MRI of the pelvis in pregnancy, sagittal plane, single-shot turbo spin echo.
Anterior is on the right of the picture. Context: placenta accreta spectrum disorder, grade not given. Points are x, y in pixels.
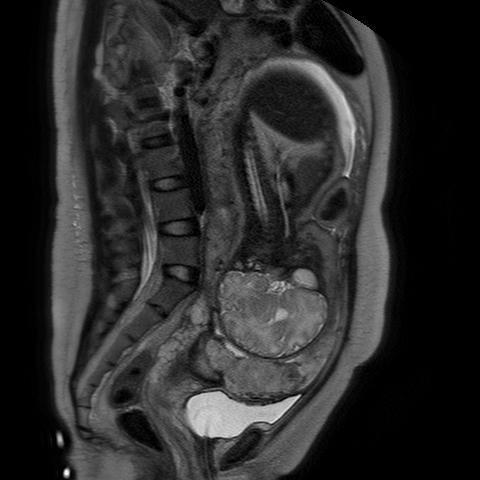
Maternal bowel: (334, 48).
Fetal trunk: (289, 104).
Maternal vertebral body: (182, 250).
Subcutaneous fat: (77, 252).
Fetal brain: (235, 305).
Rectum or sigmoid colon: (136, 425).